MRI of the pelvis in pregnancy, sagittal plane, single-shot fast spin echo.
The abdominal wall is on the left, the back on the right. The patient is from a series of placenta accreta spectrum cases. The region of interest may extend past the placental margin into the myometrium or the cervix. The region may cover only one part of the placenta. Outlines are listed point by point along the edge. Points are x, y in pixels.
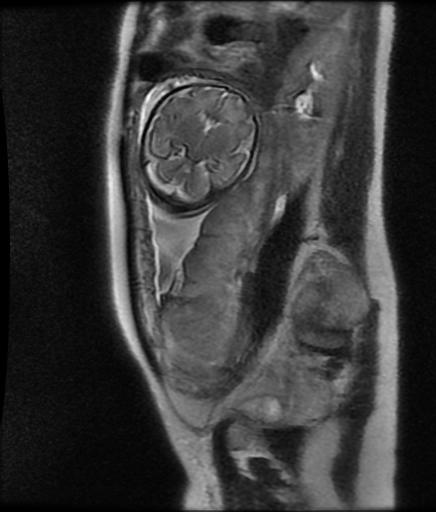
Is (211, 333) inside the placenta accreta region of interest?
Yes, it lies within the region.
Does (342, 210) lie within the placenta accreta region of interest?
No, it is outside.
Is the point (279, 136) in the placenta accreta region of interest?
No, it lies outside the region.
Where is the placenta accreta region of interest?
Placenta accreta region of interest: outline 267,164 275,167 272,207 255,263 239,370 221,394 191,394 167,376 159,355 167,300 182,298 187,258 201,240 202,221.